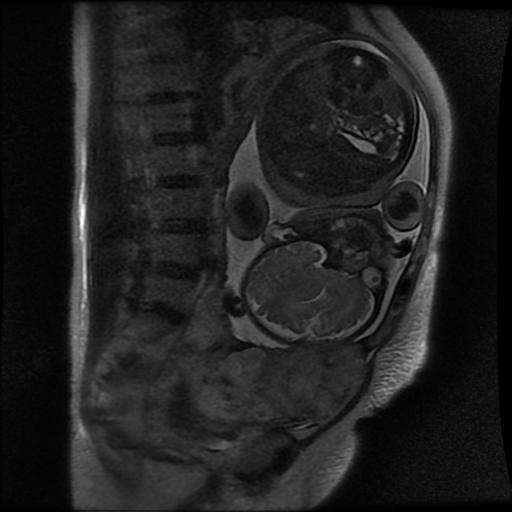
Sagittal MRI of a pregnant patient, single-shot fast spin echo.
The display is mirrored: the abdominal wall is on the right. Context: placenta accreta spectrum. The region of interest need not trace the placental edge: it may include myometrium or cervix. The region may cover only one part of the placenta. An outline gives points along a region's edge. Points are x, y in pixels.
- At its thickest the region of interest for placenta accreta measures about 45% of its long extent.
Position of the region of interest for placenta accreta: outline (213, 277) (205, 279) (156, 382) (150, 426) (178, 439) (233, 440) (242, 432) (333, 413) (365, 369) (361, 344) (318, 350) (241, 344).